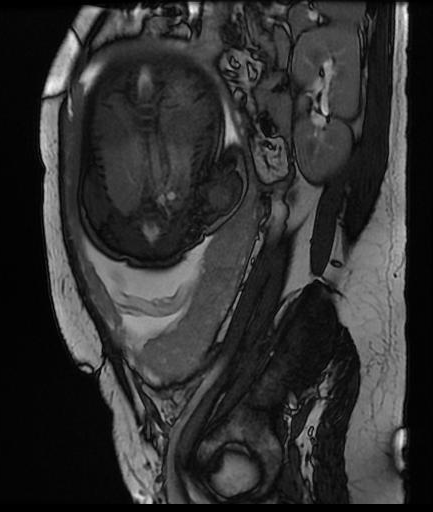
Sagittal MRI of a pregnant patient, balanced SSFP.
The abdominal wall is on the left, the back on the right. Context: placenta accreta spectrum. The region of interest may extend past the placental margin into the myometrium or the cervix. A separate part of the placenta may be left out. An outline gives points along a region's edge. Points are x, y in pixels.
- From top to bottom the placental region of interest covers roughly 40% of the picture.
- It takes up about 4% of the picture's area.
Position of the placental region of interest: outline (255, 181) (260, 203) (255, 235) (211, 344) (193, 368) (178, 382) (149, 385) (125, 360) (100, 302) (83, 274) (66, 203) (76, 231) (119, 319) (122, 340) (135, 353) (145, 350) (155, 339) (179, 327) (199, 294) (208, 268) (210, 245) (235, 217) (245, 194).